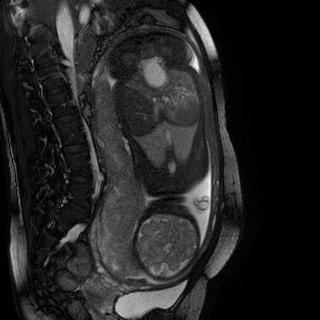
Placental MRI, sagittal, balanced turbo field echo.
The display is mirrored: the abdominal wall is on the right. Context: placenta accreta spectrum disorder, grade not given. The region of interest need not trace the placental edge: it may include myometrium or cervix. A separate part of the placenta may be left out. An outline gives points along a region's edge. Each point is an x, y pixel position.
- The placenta accreta region of interest takes up about 8% of the picture's area.
- From top to bottom the region covers roughly 75% of the picture.
Placenta accreta region of interest: outline 100,67 93,79 94,100 90,119 95,145 105,173 90,231 97,266 84,281 83,290 87,301 95,309 107,311 121,294 130,291 125,283 126,278 139,274 140,268 129,246 131,234 145,204 121,144 111,109 109,89.